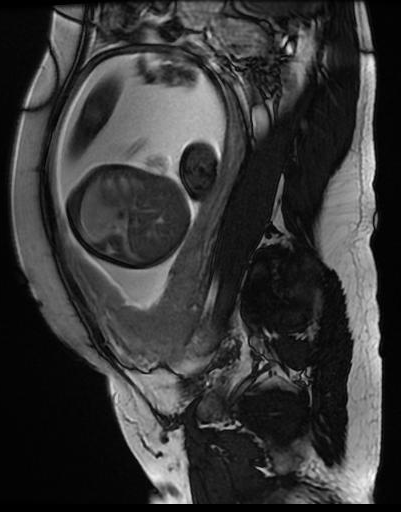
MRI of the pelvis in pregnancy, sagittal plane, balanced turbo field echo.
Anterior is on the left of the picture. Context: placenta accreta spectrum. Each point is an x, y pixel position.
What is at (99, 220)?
Fetal brain.
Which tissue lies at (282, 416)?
Femoral head.
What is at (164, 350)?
Placenta.
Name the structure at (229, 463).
Hip or thigh muscle.
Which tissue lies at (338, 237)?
Subcutaneous fat.